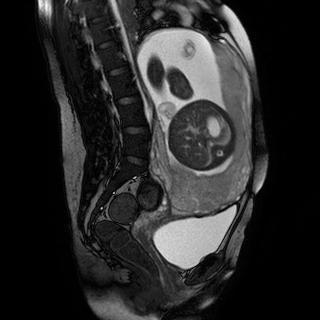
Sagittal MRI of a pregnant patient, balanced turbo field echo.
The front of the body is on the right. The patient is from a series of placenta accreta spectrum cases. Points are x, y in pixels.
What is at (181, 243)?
Maternal bladder.
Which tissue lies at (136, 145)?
Maternal vertebral body.
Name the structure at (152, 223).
Cervix.
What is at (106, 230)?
Rectum or sigmoid colon.
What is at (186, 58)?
Amniotic fluid.